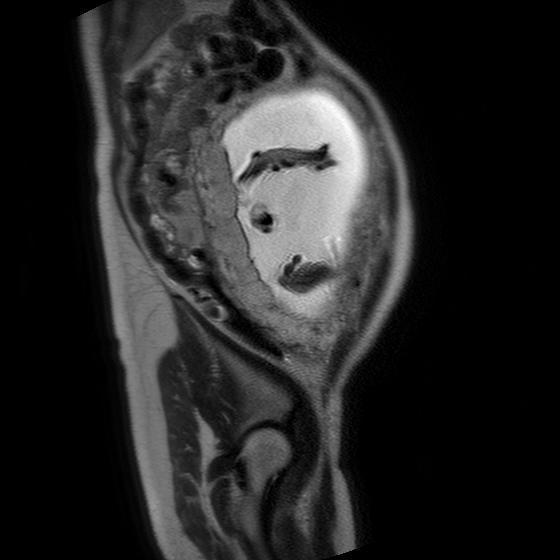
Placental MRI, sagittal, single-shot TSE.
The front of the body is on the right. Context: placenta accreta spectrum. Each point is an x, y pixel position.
Maternal bowel: (239, 64) and (181, 227).
Amniotic fluid: (249, 133).
Placenta: (224, 185) and (256, 293).
Hip or thigh muscle: (280, 491).